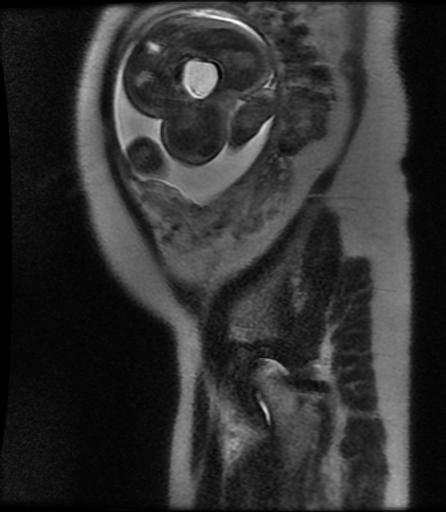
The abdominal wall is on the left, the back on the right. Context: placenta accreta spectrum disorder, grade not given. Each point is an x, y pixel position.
Sagittal MRI of the gravid uterus, single-shot fast spin echo.
{"subcutaneous fat": "(384, 110), (351, 197) and (385, 321)", "amniotic fluid": "(229, 165)", "placenta": "(155, 215)"}